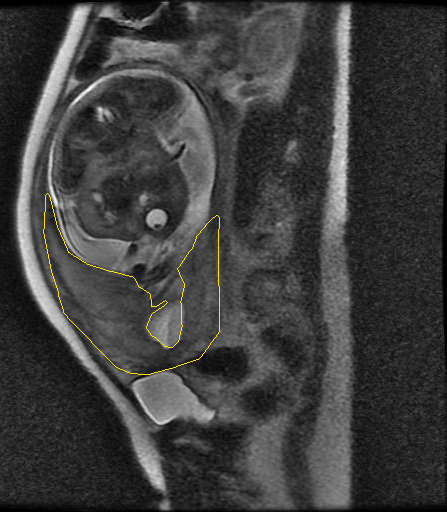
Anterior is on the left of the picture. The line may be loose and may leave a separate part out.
Sagittal MRI of a pregnant patient, single-shot turbo spin echo (ssh-TSE), with an outline drawn in.
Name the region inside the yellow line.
The region of interest for placenta accreta. It fills about 6% of the picture.